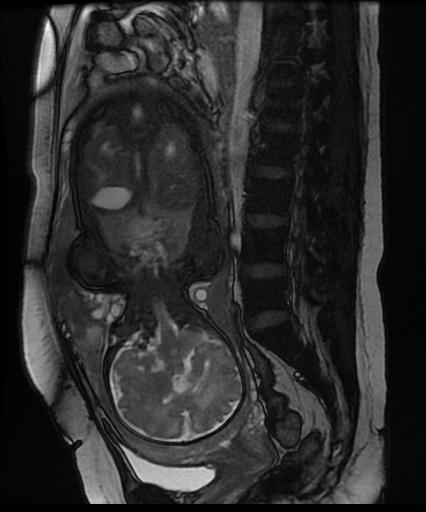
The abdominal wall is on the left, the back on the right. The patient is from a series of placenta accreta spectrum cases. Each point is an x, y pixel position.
Sagittal MRI of the gravid uterus, balanced SSFP.
Fetal trunk: (144, 230).
Maternal vertebral body: (262, 245) and (261, 295).
Fetal face or neck: (164, 287).
Fetal brain: (150, 387).